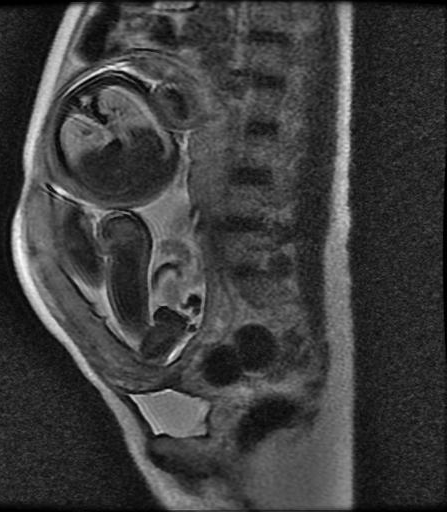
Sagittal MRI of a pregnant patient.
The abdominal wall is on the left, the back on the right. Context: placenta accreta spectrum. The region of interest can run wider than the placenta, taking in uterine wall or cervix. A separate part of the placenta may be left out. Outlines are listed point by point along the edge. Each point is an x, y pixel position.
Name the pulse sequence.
Single-shot turbo spin echo.
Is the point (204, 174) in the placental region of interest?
Yes.
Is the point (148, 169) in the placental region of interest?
No, it lies outside the region.
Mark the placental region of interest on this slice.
Placental region of interest: outline 149,55 195,76 227,113 227,136 217,173 216,214 222,276 233,313 203,360 178,382 134,391 113,381 56,299 27,240 25,207 47,190 59,269 136,361 146,366 169,366 184,354 204,316 202,213 193,198 189,172 194,134 208,105 195,82 151,76 145,71 139,61.